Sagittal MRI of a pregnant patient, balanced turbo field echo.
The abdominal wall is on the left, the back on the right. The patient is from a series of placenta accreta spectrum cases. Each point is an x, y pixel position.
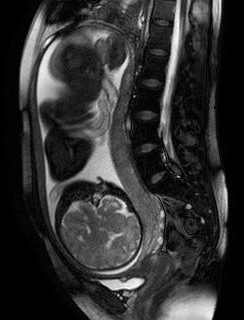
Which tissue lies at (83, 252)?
Fetal brain.
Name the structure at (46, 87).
Amniotic fluid.
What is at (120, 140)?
Placenta.
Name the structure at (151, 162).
Maternal vertebral body.
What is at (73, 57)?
Fetal trunk.